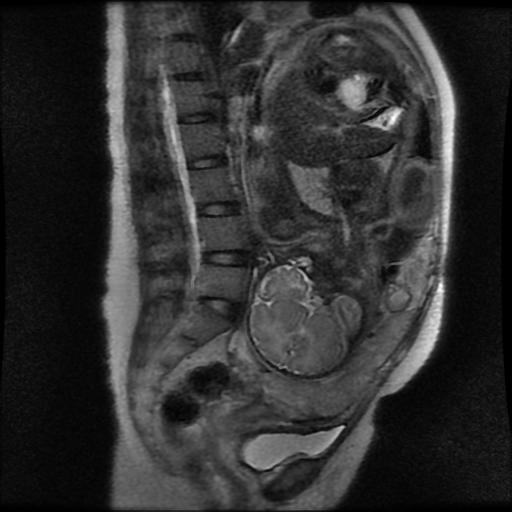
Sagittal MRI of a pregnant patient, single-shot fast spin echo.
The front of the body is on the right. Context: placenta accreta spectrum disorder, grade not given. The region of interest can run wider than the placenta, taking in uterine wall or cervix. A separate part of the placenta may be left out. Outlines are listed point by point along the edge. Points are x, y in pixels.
{"region of interest for placenta accreta": "outline 435,234 397,262 396,281 364,350 325,385 270,373 255,362 238,331 231,332 226,353 235,373 206,412 206,430 222,440 259,429 302,432 333,427 351,414 421,315 437,268"}
The region spans about 40% of the picture's height.